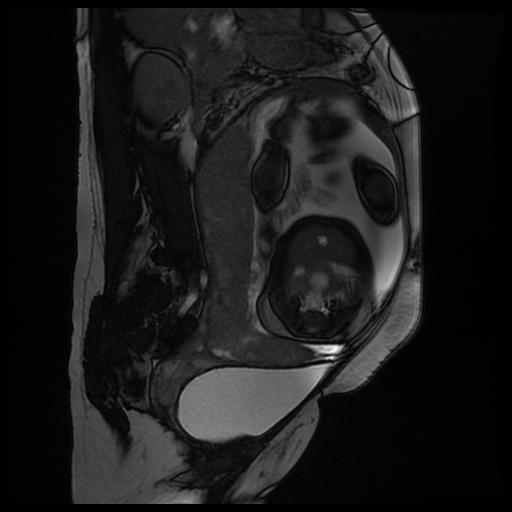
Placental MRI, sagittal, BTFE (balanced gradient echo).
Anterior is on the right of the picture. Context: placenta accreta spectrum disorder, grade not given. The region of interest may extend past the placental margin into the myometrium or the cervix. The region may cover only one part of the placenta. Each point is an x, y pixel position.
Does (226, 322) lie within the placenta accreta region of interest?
Yes, it lies within the region.
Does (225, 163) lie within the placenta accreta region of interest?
Yes, it is inside.
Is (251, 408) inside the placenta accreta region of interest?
No, it is outside.